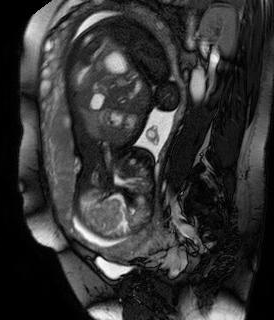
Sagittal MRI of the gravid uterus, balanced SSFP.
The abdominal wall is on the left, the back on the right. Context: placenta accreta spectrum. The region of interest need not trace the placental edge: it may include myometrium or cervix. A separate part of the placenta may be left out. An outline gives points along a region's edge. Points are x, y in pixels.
The placenta accreta region of interest takes up about 5% of the picture's area. It spans about 55% of the picture's height.
Placenta accreta region of interest: outline (58, 86) (63, 87) (63, 103) (73, 165) (68, 206) (71, 223) (77, 233) (89, 243) (102, 248) (114, 246) (145, 228) (156, 215) (158, 191) (161, 205) (161, 224) (155, 243) (147, 253) (127, 261) (101, 255) (80, 241) (63, 226) (52, 198) (42, 138) (50, 105).